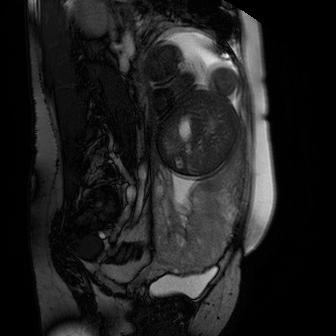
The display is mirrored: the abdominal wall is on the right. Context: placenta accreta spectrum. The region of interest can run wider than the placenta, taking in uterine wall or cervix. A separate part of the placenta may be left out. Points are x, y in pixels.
MRI of the pelvis in pregnancy, sagittal plane, balanced SSFP.
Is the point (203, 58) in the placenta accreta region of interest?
No, it lies outside the region.
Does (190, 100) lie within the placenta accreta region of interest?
No, it lies outside the region.
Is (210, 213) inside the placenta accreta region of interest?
Yes, it is inside.